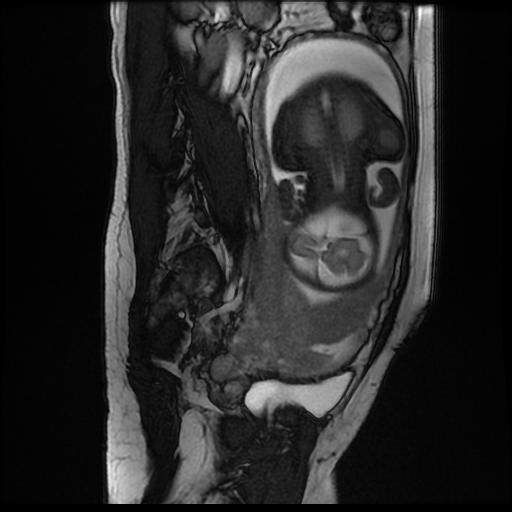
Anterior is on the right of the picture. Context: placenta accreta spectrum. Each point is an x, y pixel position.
MRI of the pelvis in pregnancy, sagittal plane, balanced steady-state free precession.
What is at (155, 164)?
Paraspinal muscle.
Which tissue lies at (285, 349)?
Placenta.
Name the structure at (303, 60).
Amniotic fluid.
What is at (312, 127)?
Fetal trunk.
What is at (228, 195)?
Iliopsoas muscle.